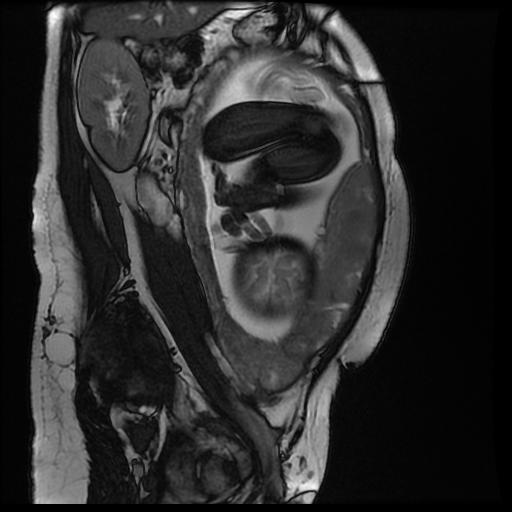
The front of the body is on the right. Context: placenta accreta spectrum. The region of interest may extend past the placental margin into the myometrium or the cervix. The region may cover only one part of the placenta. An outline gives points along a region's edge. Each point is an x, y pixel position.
Placental MRI, sagittal, balanced steady-state free precession.
Measurements: The placenta accreta region of interest takes up about 6% of the picture's area.
Placenta accreta region of interest: outline 187,121 178,150 178,199 184,233 218,332 230,361 245,379 260,388 283,389 353,300 373,240 369,178 360,162 343,182 329,208 311,288 290,323 290,333 261,345 228,318 213,281 201,219 204,195 194,176 194,146.